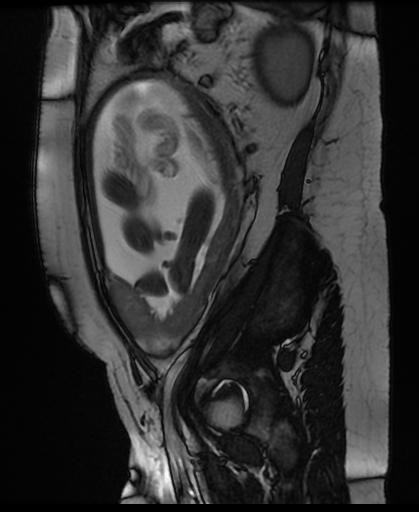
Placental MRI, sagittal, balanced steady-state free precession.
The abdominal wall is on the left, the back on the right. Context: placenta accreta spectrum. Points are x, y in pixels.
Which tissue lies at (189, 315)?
Placenta.
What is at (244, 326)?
Iliopsoas muscle.
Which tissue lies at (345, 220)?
Subcutaneous fat.
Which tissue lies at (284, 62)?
Maternal kidney.
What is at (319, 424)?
Gluteal muscle.